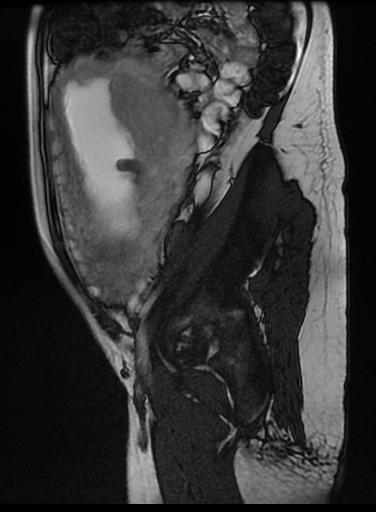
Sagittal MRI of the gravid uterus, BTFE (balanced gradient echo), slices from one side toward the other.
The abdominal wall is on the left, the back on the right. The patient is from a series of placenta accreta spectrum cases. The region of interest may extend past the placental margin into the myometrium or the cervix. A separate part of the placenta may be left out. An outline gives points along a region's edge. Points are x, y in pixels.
Image 1: region of interest for placenta accreta, outline 139,57 161,74 192,117 191,175 161,238 160,259 140,235 137,199 143,158 110,93 114,71.
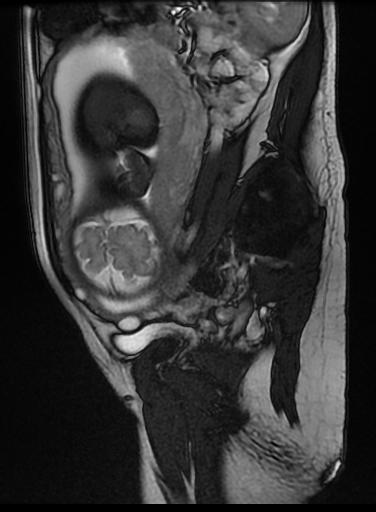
Image 2: region of interest, outline 134,32 161,45 179,63 208,113 201,156 183,217 182,235 176,246 181,266 174,276 165,275 166,238 150,206 151,188 159,167 162,125 157,107 126,58 121,44 129,33.
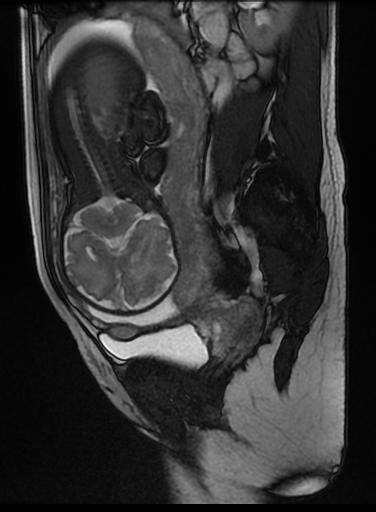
Image 3: region of interest, outline 137,20 150,20 172,38 194,67 207,97 210,127 203,195 219,259 212,287 203,302 188,312 177,305 173,292 181,273 161,193 173,122 136,39.
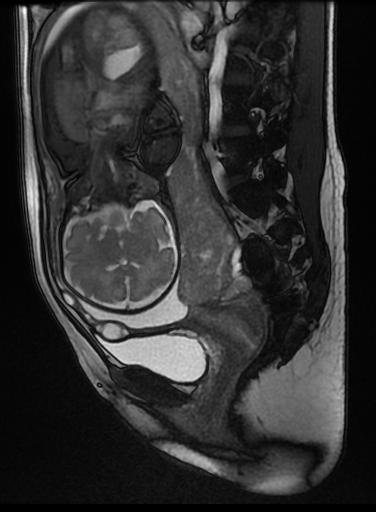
Image 4: region of interest, outline 154,4 163,4 175,15 186,53 203,81 206,128 199,150 223,197 236,237 229,255 232,276 219,300 252,294 265,312 267,331 260,347 241,359 214,332 189,322 190,310 179,291 184,245 170,180 184,148 185,128 164,86 157,41 139,9.
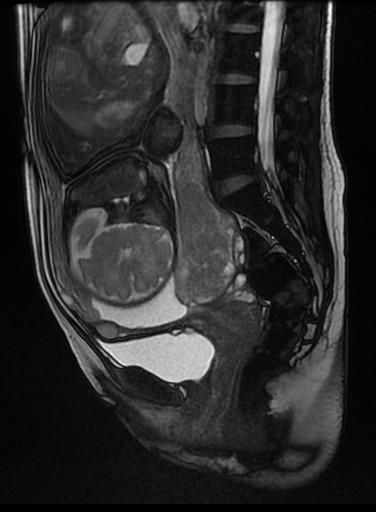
Image 5: region of interest, outline 188,57 195,57 193,103 207,186 216,205 238,224 232,248 234,274 224,299 252,302 259,306 262,318 257,342 240,356 190,322 188,310 176,293 179,231 174,170 183,153 185,130 171,90 178,65.
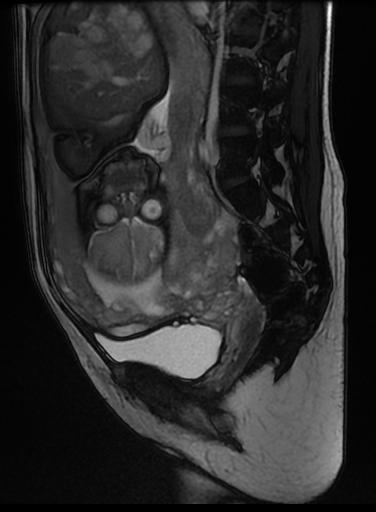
Image 6: region of interest, outline 176,2 211,56 205,124 197,136 198,160 238,234 241,265 235,281 218,297 185,299 169,290 162,273 172,235 166,178 172,158 173,62 153,7.
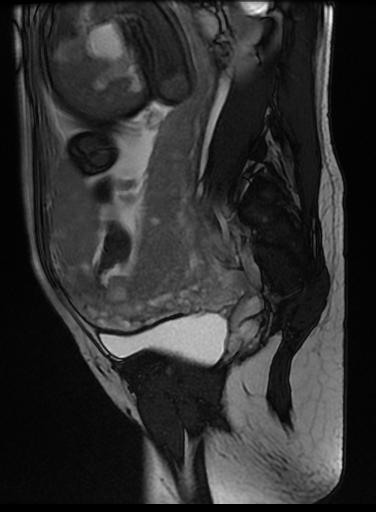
Image 7: region of interest, outline 201,38 212,62 213,90 199,137 196,307 142,330 116,333 91,325 57,282 44,240 46,187 57,162 69,160 98,202 91,257 99,282 105,288 113,275 132,277 156,138 164,118 199,85 194,41.
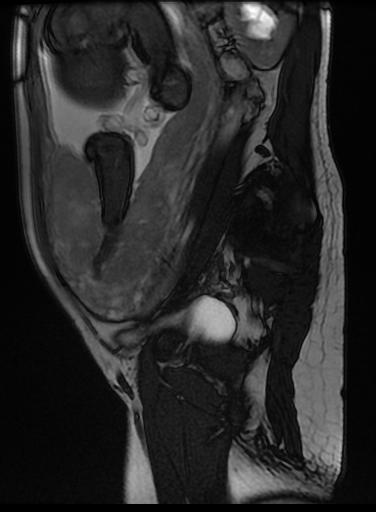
Image 8: region of interest, outline 189,14 217,72 216,120 154,281 137,311 128,319 113,322 83,305 56,267 45,221 45,166 55,146 62,146 95,181 101,234 91,272 104,283 116,265 156,144 189,101 193,88 186,39.
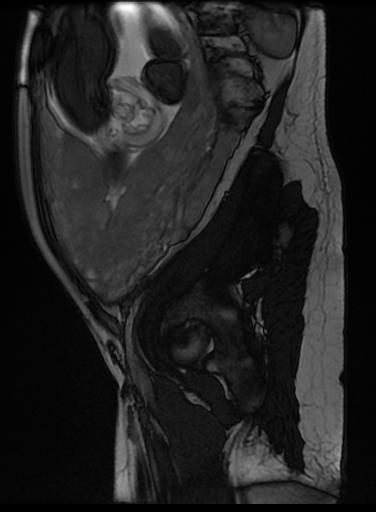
Image 9: region of interest, outline 194,60 210,90 217,136 176,213 169,246 126,295 104,302 49,231 38,131 56,125 91,149 102,165 99,198 112,211 130,170 159,144 180,110.
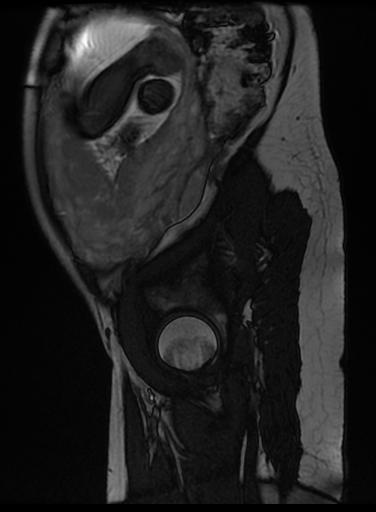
Image 10: region of interest, outline 192,65 205,144 160,242 146,259 131,257 108,273 83,263 50,212 36,147 44,107 53,104 113,190 129,154 172,114 183,71.